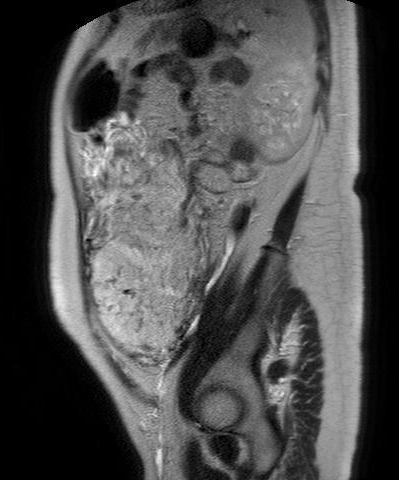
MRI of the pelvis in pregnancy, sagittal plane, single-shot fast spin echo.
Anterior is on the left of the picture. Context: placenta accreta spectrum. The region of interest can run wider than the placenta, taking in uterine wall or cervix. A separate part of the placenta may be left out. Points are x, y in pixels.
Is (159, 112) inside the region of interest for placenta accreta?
No.
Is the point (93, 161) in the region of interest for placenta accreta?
No.
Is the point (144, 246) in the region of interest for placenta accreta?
Yes, it lies within the region.